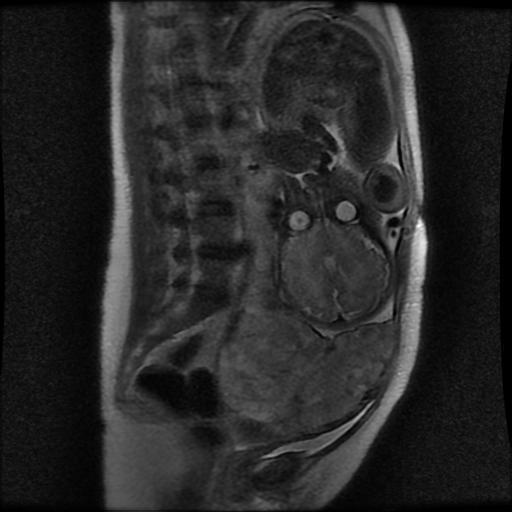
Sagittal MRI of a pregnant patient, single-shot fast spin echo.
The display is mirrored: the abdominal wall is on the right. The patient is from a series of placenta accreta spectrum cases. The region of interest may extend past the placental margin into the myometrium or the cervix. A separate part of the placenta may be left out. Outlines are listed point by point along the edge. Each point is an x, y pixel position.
Position of the placenta accreta region of interest: outline (240, 156) (244, 288) (223, 345) (220, 377) (231, 439) (243, 452) (274, 449) (348, 418) (400, 347) (397, 317) (322, 337) (292, 315) (276, 293) (268, 175).
At its thickest the region measures about 40% of its long extent.